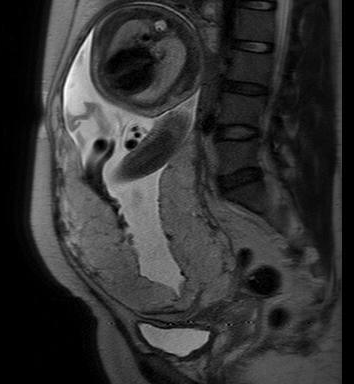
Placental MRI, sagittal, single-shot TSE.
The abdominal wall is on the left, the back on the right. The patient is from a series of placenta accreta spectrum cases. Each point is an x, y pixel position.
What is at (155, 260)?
Amniotic fluid.
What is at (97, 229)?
Placenta.
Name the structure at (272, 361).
Gluteal muscle.
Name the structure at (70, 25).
Subcutaneous fat.